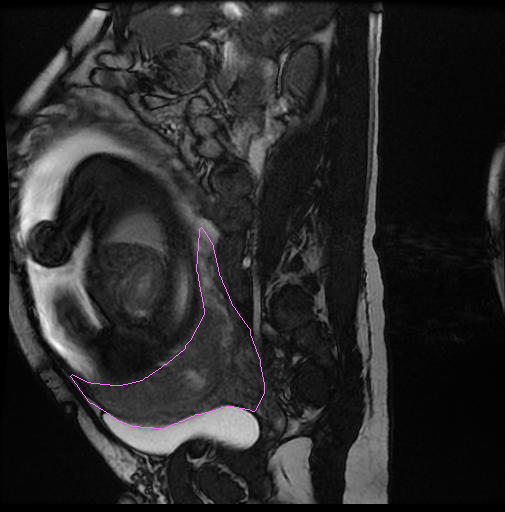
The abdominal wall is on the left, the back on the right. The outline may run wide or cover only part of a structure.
Sagittal MRI of the gravid uterus, balanced turbo field echo, with an outline drawn in.
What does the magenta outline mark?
The placental region of interest. At its thickest the region measures about 35% of its long extent. From top to bottom the region covers roughly 40% of the picture.